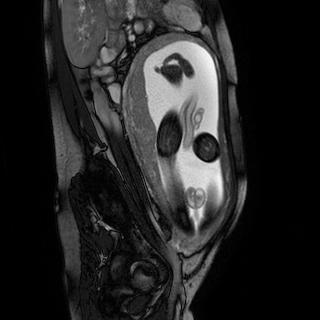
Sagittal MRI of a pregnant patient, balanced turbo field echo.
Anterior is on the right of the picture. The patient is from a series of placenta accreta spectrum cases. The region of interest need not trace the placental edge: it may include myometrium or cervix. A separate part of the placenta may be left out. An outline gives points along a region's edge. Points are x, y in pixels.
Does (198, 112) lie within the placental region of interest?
No.
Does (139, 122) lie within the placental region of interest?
Yes, it lies within the region.
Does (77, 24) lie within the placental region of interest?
No, it lies outside the region.
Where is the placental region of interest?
Placental region of interest: outline (181, 32) (160, 35) (142, 47) (131, 64) (123, 85) (122, 97) (122, 111) (129, 138) (146, 185) (163, 217) (176, 226) (156, 172) (155, 132) (148, 116) (142, 62) (154, 49) (178, 39) (194, 41) (208, 49) (201, 38).